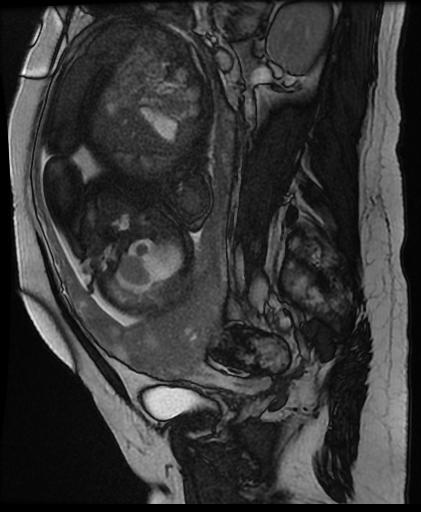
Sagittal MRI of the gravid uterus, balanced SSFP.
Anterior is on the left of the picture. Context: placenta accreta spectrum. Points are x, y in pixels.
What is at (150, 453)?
Subcutaneous fat.
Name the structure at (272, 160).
Iliopsoas muscle.
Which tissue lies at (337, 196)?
Paraspinal muscle.
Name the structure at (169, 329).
Placenta.
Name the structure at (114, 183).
Fetal limb.